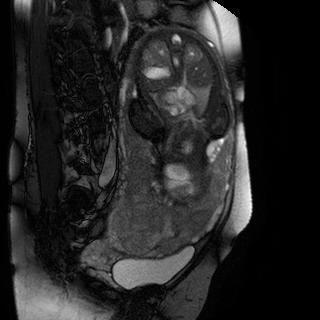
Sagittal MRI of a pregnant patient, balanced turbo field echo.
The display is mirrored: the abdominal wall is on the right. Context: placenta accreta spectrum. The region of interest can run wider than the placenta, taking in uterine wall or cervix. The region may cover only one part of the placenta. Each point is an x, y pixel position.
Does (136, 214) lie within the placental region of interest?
Yes.
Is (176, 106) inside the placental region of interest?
No, it lies outside the region.